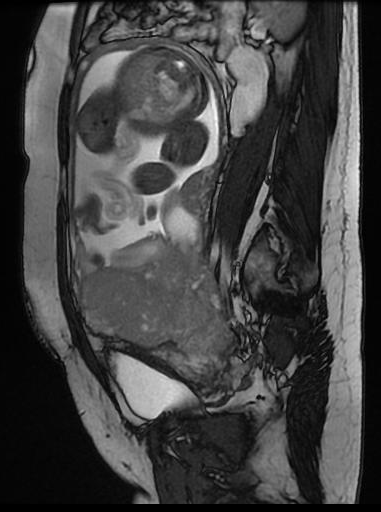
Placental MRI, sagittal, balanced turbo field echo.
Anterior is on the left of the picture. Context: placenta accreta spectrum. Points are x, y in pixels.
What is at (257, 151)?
Iliopsoas muscle.
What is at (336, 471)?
Subcutaneous fat.
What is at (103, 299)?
Placenta.
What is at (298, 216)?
Paraspinal muscle.
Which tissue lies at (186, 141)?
Fetal limb.